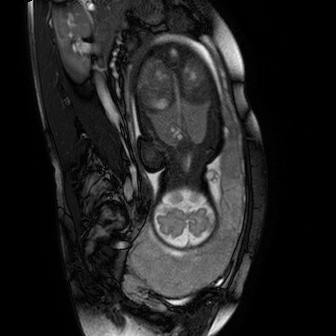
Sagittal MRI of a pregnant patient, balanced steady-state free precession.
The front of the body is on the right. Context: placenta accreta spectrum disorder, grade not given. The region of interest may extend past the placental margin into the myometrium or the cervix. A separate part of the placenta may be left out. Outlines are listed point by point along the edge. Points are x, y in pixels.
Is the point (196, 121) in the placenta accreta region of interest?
No, it is outside.
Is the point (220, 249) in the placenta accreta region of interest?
Yes, it is inside.
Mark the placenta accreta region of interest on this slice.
Placenta accreta region of interest: outline 225,108 229,133 221,169 223,200 214,235 201,248 176,257 159,244 145,223 127,265 126,283 134,295 147,295 150,289 169,299 182,298 210,284 228,267 243,233 245,165 241,136.